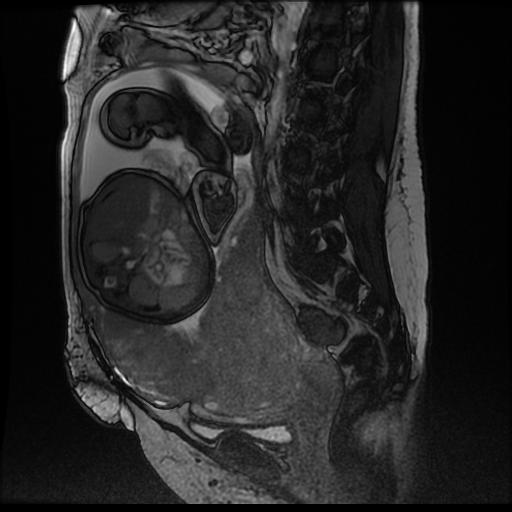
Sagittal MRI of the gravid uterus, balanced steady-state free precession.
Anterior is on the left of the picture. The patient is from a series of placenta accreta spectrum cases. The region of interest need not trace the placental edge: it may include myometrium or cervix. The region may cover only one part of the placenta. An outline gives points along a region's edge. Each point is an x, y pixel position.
Measurements: From top to bottom the placental region of interest covers roughly 45% of the picture.
Position of the placental region of interest: outline 258,203 267,270 277,291 306,341 326,345 342,370 341,396 313,426 209,426 194,421 186,402 159,407 119,376 82,294 105,313 196,334 217,285 222,252.